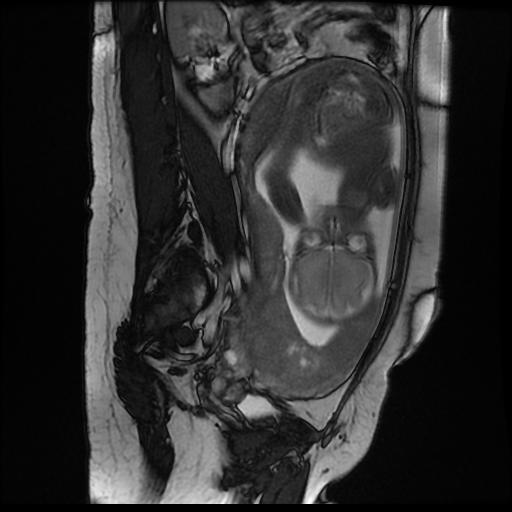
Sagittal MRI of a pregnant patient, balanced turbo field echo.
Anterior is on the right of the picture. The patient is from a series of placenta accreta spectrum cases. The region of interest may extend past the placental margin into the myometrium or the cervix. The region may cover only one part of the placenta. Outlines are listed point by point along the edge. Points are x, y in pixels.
Region of interest for placenta accreta: outline 247,180 240,188 254,259 245,289 227,311 228,363 250,384 280,399 303,401 321,396 339,386 358,365 376,327 383,298 356,321 344,324 325,348 311,347 299,334 281,289 282,231.
The region spans about 45% of the picture's height. It fills about 5% of the picture.